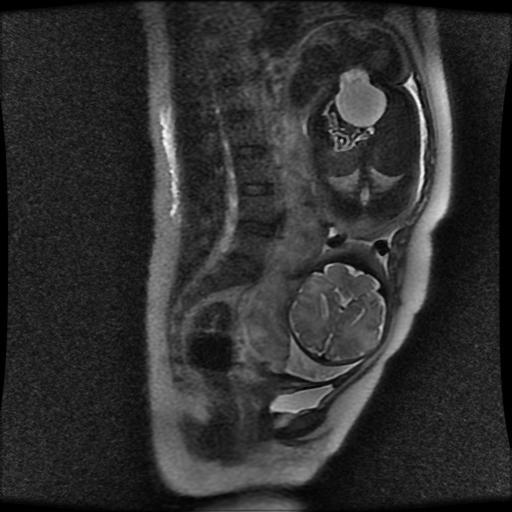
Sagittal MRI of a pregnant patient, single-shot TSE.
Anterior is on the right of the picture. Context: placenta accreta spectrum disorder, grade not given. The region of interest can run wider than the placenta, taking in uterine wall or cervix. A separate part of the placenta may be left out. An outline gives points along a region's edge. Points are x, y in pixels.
The region of interest for placenta accreta fills about 4% of the picture.
Region of interest for placenta accreta: outline 279,93 273,148 282,170 282,226 271,244 263,277 241,293 239,332 234,337 235,387 254,394 281,385 289,341 280,307 324,237 324,215 311,188 307,149 296,117 280,105.